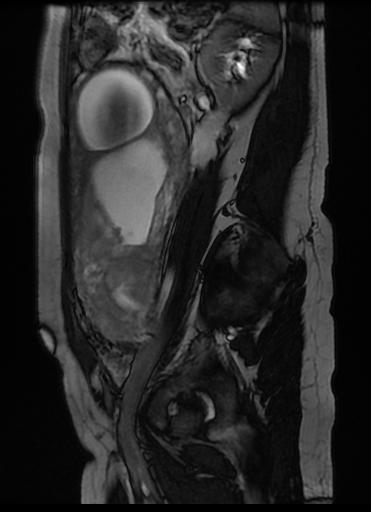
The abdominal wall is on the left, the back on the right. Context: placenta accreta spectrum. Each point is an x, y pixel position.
Sagittal MRI of the gravid uterus, balanced turbo field echo.
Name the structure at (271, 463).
Gluteal muscle.
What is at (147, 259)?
Placenta.
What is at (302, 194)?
Subcutaneous fat.
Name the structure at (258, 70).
Maternal kidney.
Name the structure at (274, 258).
Hip bone.